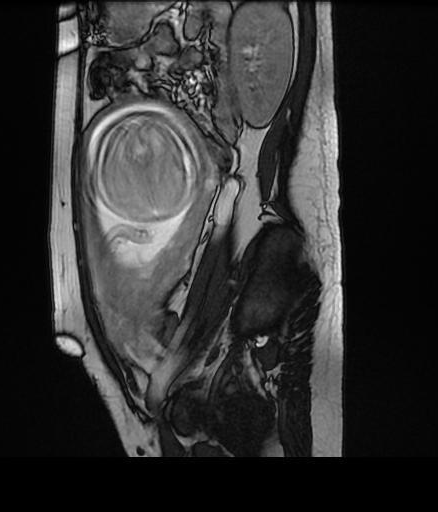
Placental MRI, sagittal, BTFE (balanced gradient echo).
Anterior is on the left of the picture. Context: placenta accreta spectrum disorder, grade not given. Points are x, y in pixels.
Position of the maternal kidney: (277, 40).
Position of the paraspinal muscle: (282, 143).
Position of the fetal brain: (123, 190).
Position of the placenta: (169, 265) and (137, 317).
Position of the iliopsoas muscle: (182, 377).
Position of the gluteal muscle: (293, 389).